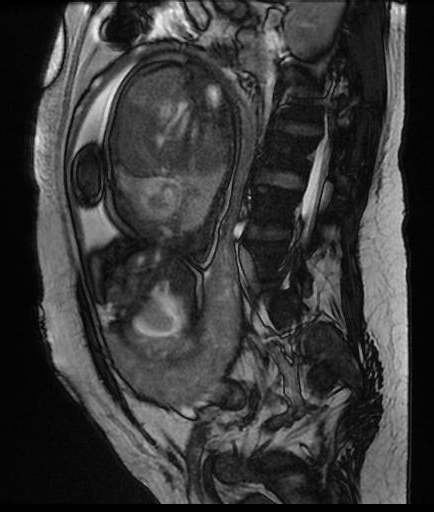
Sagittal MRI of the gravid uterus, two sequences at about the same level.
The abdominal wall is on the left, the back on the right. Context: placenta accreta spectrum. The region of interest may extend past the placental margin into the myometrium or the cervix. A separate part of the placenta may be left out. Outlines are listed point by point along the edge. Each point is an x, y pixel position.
Image 1, balanced SSFP: placenta accreta region of interest, outline (241, 101) (253, 108) (254, 138) (229, 243) (234, 247) (242, 315) (236, 352) (221, 378) (185, 402) (165, 404) (137, 396) (113, 361) (104, 332) (138, 358) (153, 363) (187, 359) (203, 348) (207, 289) (231, 208) (243, 148) (245, 117).
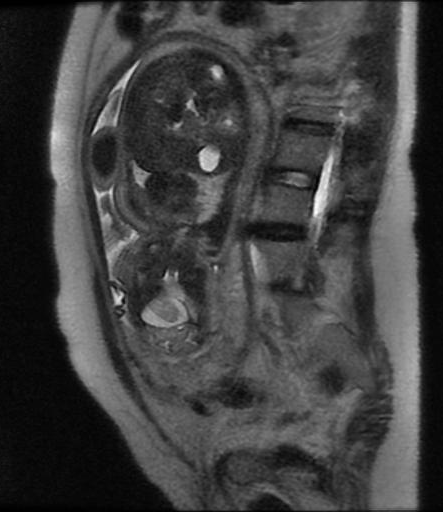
Image 2, single-shot TSE: region of interest, outline (256, 78) (266, 96) (272, 126) (257, 165) (243, 235) (249, 309) (244, 353) (229, 383) (205, 398) (170, 396) (138, 370) (119, 322) (149, 359) (167, 366) (190, 363) (211, 352) (219, 336) (221, 270) (241, 212) (258, 121).